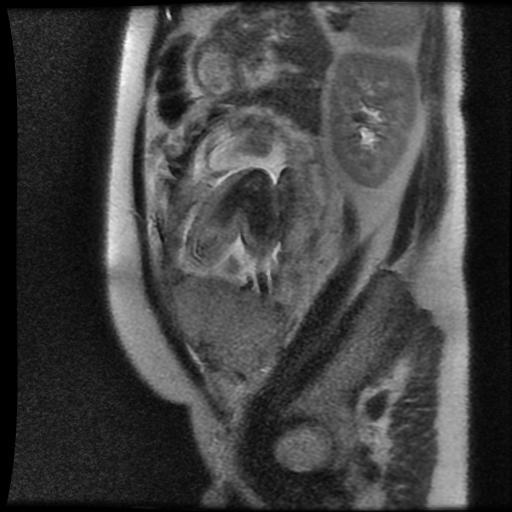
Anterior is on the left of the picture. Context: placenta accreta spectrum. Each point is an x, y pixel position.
Sagittal MRI of a pregnant patient, single-shot turbo spin echo.
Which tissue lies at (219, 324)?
Placenta.
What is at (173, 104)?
Maternal bowel.
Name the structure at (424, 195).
Paraspinal muscle.
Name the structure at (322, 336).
Iliopsoas muscle.
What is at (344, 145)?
Maternal kidney.